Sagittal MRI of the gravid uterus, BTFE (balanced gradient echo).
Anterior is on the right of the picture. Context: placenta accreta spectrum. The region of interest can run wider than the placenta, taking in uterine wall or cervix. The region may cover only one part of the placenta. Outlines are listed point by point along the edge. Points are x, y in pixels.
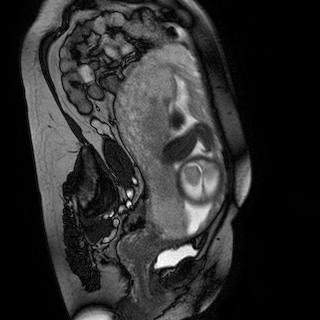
Position of the placenta accreta region of interest: outline 155,50 130,70 114,100 122,141 143,176 146,191 142,226 122,236 117,244 123,263 130,267 145,262 158,249 177,244 185,234 184,206 175,173 162,165 159,157 166,140 166,108 176,85 168,64.
The region spans about 70% of the picture's height. At its thickest the region measures about 25% of its long extent.